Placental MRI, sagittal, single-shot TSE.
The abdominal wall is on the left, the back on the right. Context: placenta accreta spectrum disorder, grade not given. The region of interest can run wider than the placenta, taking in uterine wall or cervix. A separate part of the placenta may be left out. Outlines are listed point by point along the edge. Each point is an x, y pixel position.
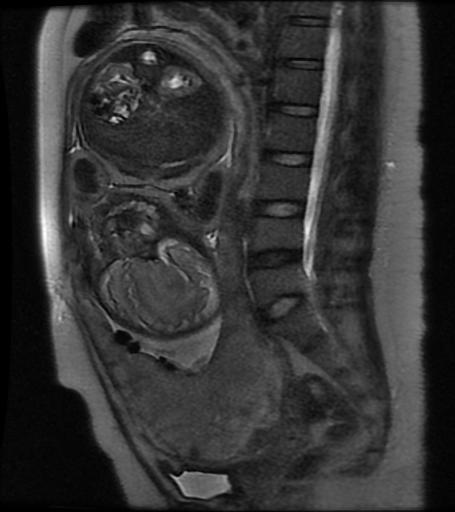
{"region of interest for placenta accreta": "outline 238,193 240,250 251,315 290,362 294,383 302,395 301,455 270,470 251,462 209,467 169,455 150,440 128,410 80,311 81,296 98,310 118,344 149,355 158,367 194,377 211,362 220,340 223,304 217,262 222,247 221,223 230,199"}
The region spans about 55% of the picture's height. It fills about 10% of the picture.